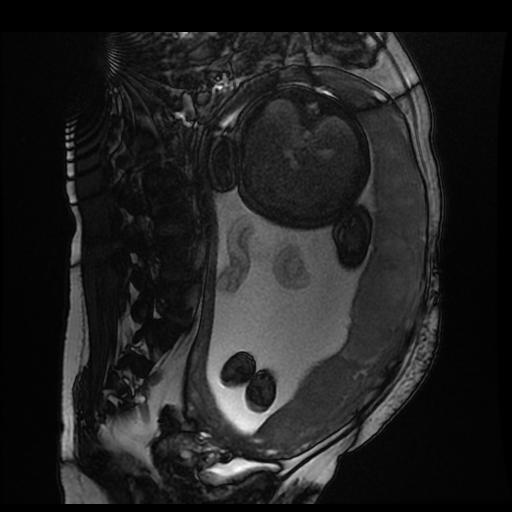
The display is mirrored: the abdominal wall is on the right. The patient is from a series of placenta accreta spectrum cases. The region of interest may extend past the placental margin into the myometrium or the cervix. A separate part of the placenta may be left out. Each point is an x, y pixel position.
MRI of the pelvis in pregnancy, sagittal plane, BTFE (balanced gradient echo).
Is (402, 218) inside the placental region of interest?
Yes.
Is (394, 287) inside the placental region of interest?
Yes.
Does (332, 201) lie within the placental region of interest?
No, it lies outside the region.